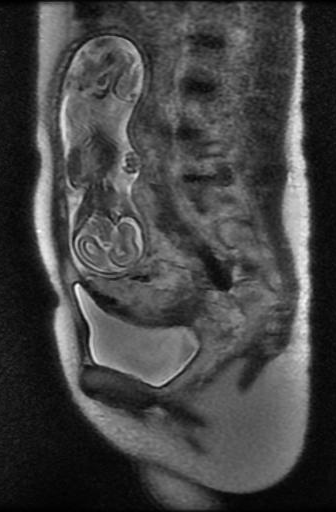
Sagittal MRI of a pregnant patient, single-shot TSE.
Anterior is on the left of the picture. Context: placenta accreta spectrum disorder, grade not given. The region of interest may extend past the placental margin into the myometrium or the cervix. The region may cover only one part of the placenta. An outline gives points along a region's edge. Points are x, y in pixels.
Placental region of interest: outline 141,175 166,187 225,305 239,315 235,330 212,339 190,326 137,324 111,316 78,287 102,277 117,276 131,283 147,283 153,277 155,248 134,200 135,181.
- From top to bottom the region covers roughly 30% of the picture.
- It takes up about 6% of the picture's area.